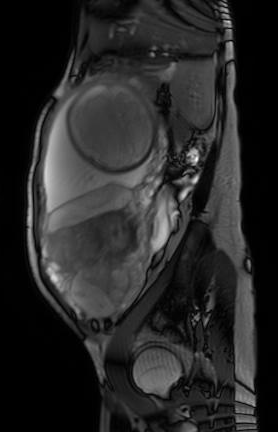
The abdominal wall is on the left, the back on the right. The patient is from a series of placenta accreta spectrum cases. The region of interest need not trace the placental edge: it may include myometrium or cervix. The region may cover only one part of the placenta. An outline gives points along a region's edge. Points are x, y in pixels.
Sagittal MRI of the gravid uterus, BTFE (balanced gradient echo).
Measurements: The placenta accreta region of interest takes up about 10% of the picture's area.
Placenta accreta region of interest: outline 109,184 154,190 146,280 118,319 72,311 45,269 40,229 49,212.